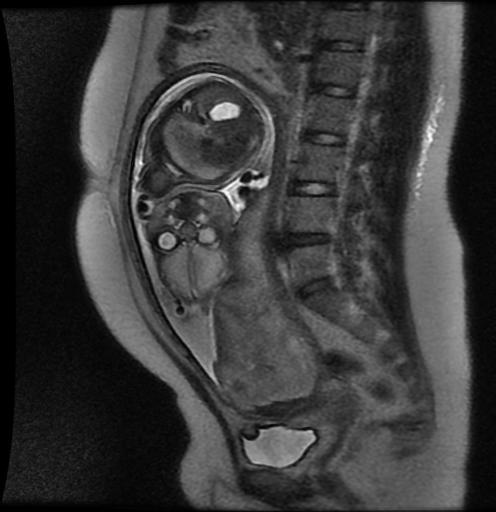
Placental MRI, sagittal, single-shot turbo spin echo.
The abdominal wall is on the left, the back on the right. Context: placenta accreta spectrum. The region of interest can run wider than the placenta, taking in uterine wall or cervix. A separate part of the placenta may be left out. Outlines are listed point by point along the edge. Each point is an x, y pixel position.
Placenta accreta region of interest: outline 268,187 281,188 269,234 273,269 319,348 324,376 313,402 282,419 249,418 230,402 219,379 214,319 220,295 239,279 241,214.
The region takes up about 6% of the picture's area. It is at most about 45% as thick as it is long.